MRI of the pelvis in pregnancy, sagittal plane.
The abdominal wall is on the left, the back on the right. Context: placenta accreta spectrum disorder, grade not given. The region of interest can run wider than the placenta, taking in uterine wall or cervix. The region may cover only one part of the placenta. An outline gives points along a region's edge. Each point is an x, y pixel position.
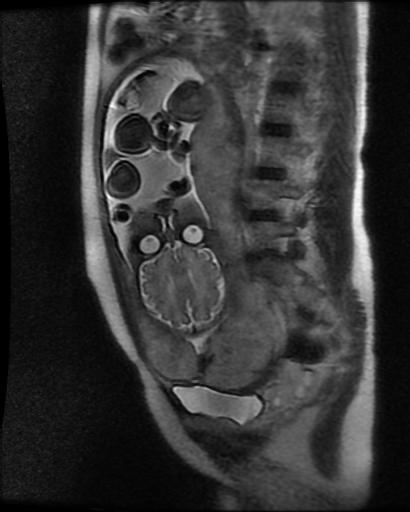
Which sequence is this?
Single-shot TSE.
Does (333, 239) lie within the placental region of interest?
No.
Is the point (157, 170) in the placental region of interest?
No, it lies outside the region.
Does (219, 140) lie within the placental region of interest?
Yes, it is inside.
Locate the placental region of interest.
Placental region of interest: outline (221, 75) (243, 123) (235, 200) (237, 217) (262, 277) (282, 314) (284, 355) (308, 369) (307, 379) (298, 393) (262, 396) (232, 391) (198, 378) (187, 381) (173, 378) (150, 358) (123, 284) (121, 254) (137, 309) (155, 328) (175, 341) (184, 342) (195, 356) (207, 351) (229, 320) (228, 259) (198, 193) (193, 149) (197, 128) (212, 109) (214, 90).